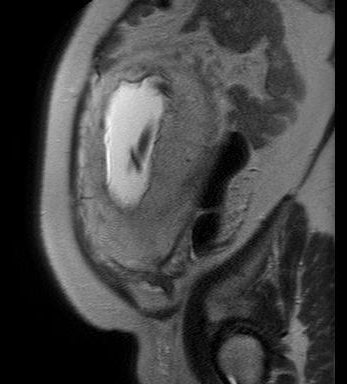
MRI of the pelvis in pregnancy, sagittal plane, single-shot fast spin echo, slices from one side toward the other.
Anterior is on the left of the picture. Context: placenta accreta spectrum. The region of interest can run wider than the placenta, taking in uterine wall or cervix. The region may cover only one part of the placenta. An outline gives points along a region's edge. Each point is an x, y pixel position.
Image 1: placenta accreta region of interest, outline 185,65 210,91 216,114 218,128 208,163 186,227 167,255 156,267 123,266 96,254 82,229 76,185 79,132 88,110 101,105 106,198 117,212 139,208 150,187 169,89.
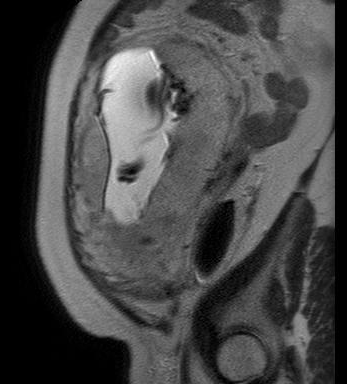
Image 2: region of interest, outline 166,35 209,50 232,69 246,93 243,118 201,196 185,276 175,291 149,298 121,293 89,274 74,247 67,187 72,134 90,112 108,148 102,213 109,211 120,228 145,215 191,105 160,55 158,44.
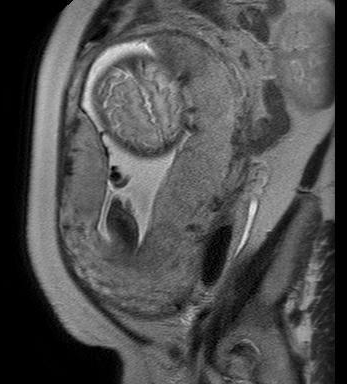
Image 3: region of interest, outline 160,33 215,48 234,67 245,88 247,121 242,181 202,243 182,307 158,317 133,312 76,279 63,254 56,202 61,162 81,109 103,156 97,240 102,251 119,262 130,263 139,256 158,192 193,139 197,118 189,85 161,55.
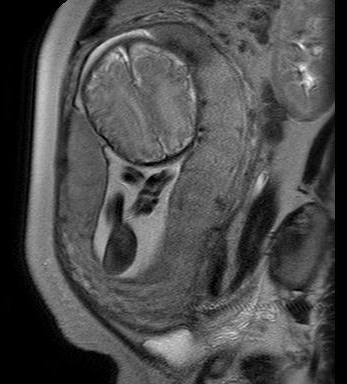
Image 4: region of interest, outline 171,27 203,37 241,75 254,99 254,151 250,180 217,239 190,311 181,322 155,325 136,323 100,306 68,267 58,211 59,177 69,116 76,110 107,164 95,217 95,265 116,281 148,271 167,237 176,182 209,123 207,83 196,58 190,50 154,34.
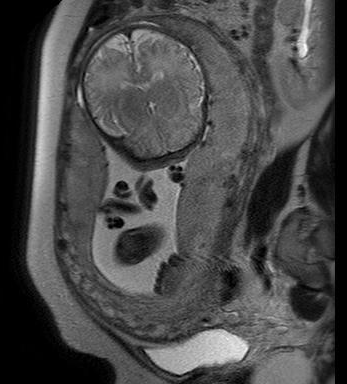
Image 5: region of interest, outline 160,15 175,15 216,30 234,46 252,70 261,110 257,155 219,277 216,325 204,329 173,324 188,282 177,225 190,158 209,132 214,90 201,55 154,19.
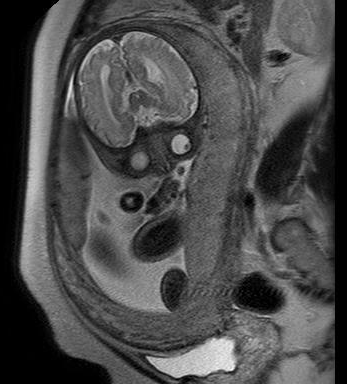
Image 6: region of interest, outline 159,17 200,23 221,40 257,89 257,129 237,207 237,252 222,329 207,337 196,319 187,269 190,176 204,144 208,90 194,54 151,23.
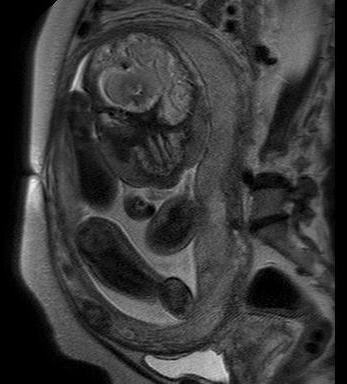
Image 7: region of interest, outline 162,14 192,20 218,33 236,51 247,78 248,142 237,171 240,234 250,249 236,305 242,313 293,323 287,349 268,368 245,368 227,358 216,340 198,260 199,239 209,214 199,179 213,123 209,90 197,60 176,37 151,21.
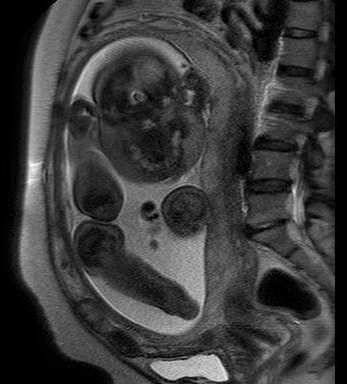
Image 8: region of interest, outline 160,14 201,26 247,64 247,113 237,142 235,178 240,223 258,267 250,301 256,312 290,318 298,328 293,350 264,369 246,373 220,346 210,348 191,335 204,318 207,298 207,241 215,214 203,187 202,164 215,107 211,81 201,67 183,51 142,30.
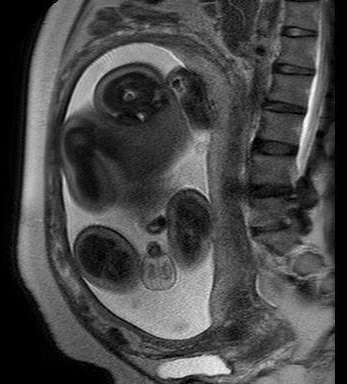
Image 9: region of interest, outline 164,25 188,26 207,37 234,65 244,86 246,112 236,167 243,229 256,293 290,329 287,346 266,355 241,359 226,354 216,341 210,299 216,277 217,214 208,169 213,109 205,78 173,53.
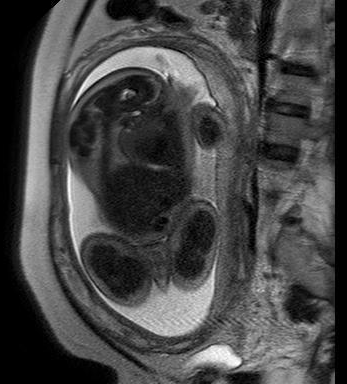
Image 10: region of interest, outline 194,36 213,46 236,69 252,117 253,137 242,193 249,255 245,300 221,330 200,340 209,326 217,289 223,228 216,194 217,152 227,138 228,122 210,84 180,42.
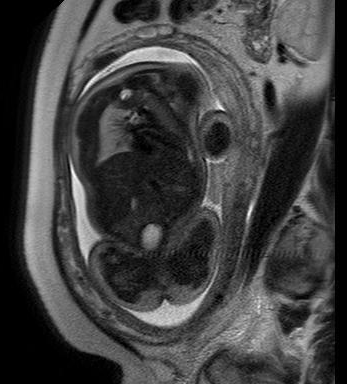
Image 11: region of interest, outline 173,35 191,35 230,61 245,78 249,101 259,122 252,186 234,268 220,302 196,319 196,312 211,289 225,249 224,197 229,162 239,147 243,129 231,115 203,66 185,53 154,43.
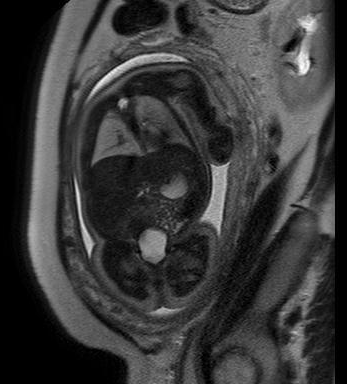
Image 12: region of interest, outline 184,41 207,48 231,63 263,121 265,154 246,219 213,299 198,313 180,320 207,289 217,266 230,169 236,149 233,121 209,75 190,59 171,51.